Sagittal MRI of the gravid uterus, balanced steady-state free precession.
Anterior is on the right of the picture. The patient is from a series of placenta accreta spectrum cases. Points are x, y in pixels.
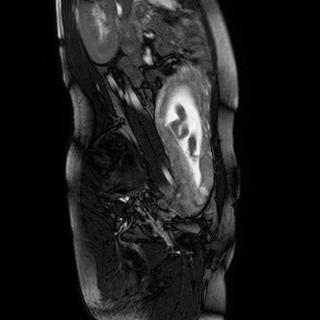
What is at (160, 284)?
Hip or thigh muscle.
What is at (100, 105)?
Paraspinal muscle.
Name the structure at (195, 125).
Amniotic fluid.
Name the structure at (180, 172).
Placenta.
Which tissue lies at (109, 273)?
Gluteal muscle.